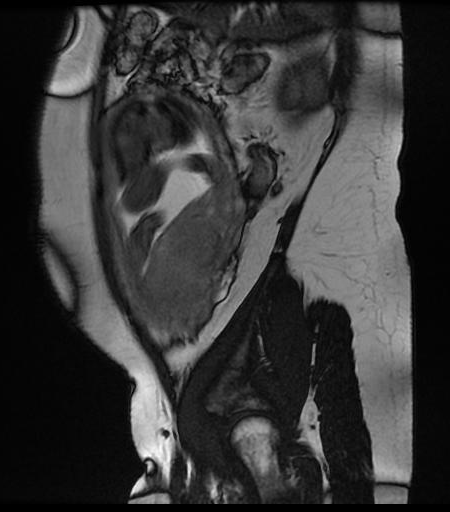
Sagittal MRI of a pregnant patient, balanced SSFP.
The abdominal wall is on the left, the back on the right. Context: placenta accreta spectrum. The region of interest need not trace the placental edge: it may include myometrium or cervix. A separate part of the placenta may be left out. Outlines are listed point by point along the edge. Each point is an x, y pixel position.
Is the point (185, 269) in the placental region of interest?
Yes.
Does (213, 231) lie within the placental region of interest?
Yes.
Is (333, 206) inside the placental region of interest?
No, it lies outside the region.
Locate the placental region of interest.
Placental region of interest: outline (238, 177) (246, 203) (244, 228) (209, 318) (191, 339) (166, 348) (142, 327) (132, 311) (132, 298) (143, 286) (154, 248) (173, 219) (211, 189).